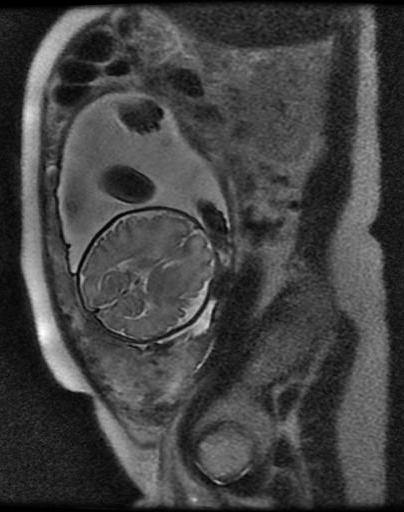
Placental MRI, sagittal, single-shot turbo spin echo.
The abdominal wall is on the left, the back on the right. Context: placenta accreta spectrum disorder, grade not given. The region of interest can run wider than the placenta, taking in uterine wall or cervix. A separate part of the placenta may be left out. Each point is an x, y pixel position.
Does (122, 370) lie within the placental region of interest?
Yes.
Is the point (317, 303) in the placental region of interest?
No, it is outside.
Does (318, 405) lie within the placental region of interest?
No, it lies outside the region.